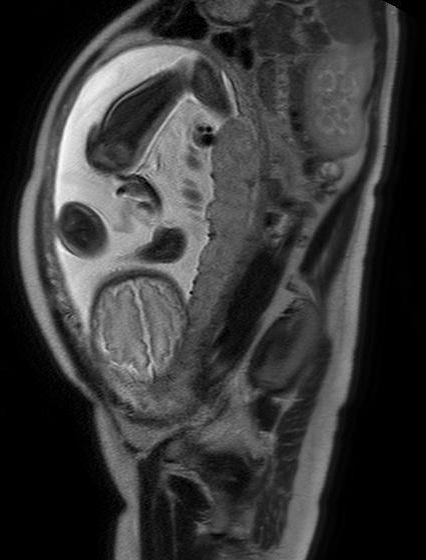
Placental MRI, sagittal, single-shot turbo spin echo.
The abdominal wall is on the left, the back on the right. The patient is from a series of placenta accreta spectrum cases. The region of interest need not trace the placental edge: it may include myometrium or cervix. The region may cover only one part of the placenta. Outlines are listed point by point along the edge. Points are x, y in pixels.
At its thickest the region of interest for placenta accreta measures about 15% of its long extent. From top to bottom the region covers roughly 55% of the picture.
Region of interest for placenta accreta: outline 245,115 263,120 268,141 259,235 204,350 195,377 202,398 189,413 160,421 136,418 117,405 89,368 140,385 159,383 175,369 188,341 199,257 214,232 209,208 219,192 213,145 231,118.